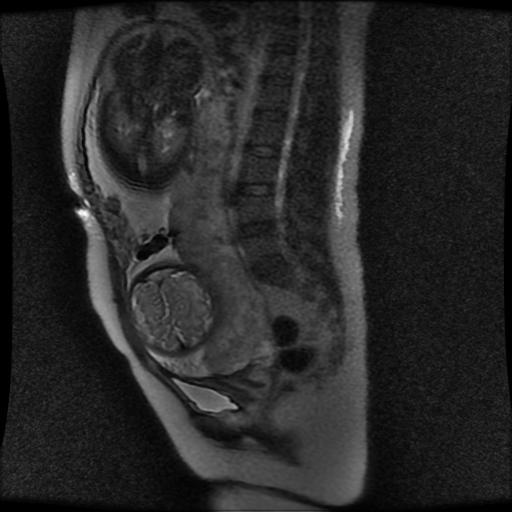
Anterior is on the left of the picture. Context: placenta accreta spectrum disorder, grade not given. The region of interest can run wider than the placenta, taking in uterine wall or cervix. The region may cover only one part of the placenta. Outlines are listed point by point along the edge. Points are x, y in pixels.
Sagittal MRI of the gravid uterus, single-shot turbo spin echo (ssh-TSE).
From top to bottom the region of interest for placenta accreta covers roughly 60% of the picture.
Position of the region of interest for placenta accreta: outline 220,87 234,104 221,188 225,220 266,310 275,355 264,370 269,387 263,402 255,405 197,379 213,375 205,349 229,309 210,275 179,254 170,230 175,182 196,150 199,109.